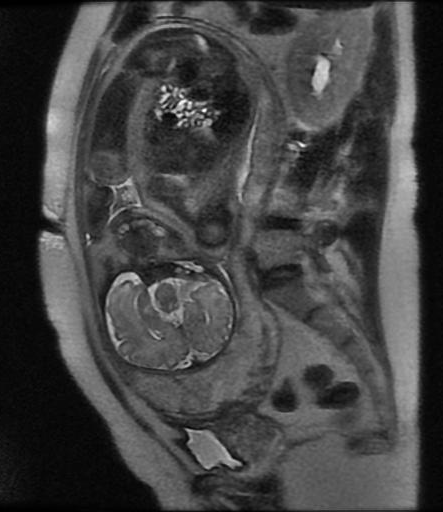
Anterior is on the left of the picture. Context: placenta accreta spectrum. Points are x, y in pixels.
Sagittal MRI of the gravid uterus, single-shot turbo spin echo (ssh-TSE).
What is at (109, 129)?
Fetal limb.
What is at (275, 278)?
Maternal bowel.
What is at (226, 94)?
Fetal trunk.
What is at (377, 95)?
Paraspinal muscle.